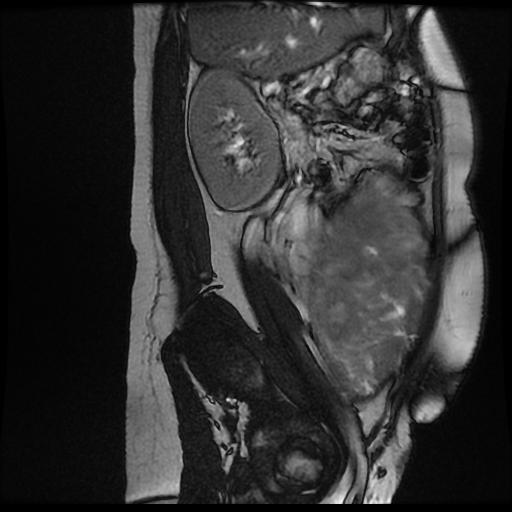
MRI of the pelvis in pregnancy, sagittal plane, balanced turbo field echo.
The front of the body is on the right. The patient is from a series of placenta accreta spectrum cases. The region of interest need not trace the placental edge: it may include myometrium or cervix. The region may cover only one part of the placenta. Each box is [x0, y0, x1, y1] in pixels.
Placenta accreta region of interest: box [300, 171, 429, 399].
- At its thickest the region measures about 55% of its long extent.